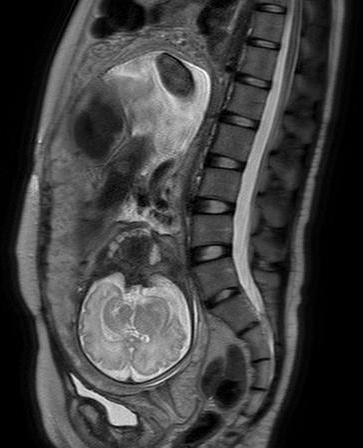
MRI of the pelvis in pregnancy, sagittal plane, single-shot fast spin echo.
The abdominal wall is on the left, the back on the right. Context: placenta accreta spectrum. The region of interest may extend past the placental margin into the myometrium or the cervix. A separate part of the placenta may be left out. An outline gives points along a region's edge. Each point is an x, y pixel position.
- At its thickest the placental region of interest measures about 15% of its long extent.
- It fills about 6% of the picture.
Position of the placental region of interest: outline 66,110 67,146 70,150 77,185 72,278 74,341 99,377 121,386 144,386 164,382 198,361 196,364 198,403 177,424 150,414 86,382 61,345 42,283 42,260 45,174 49,144.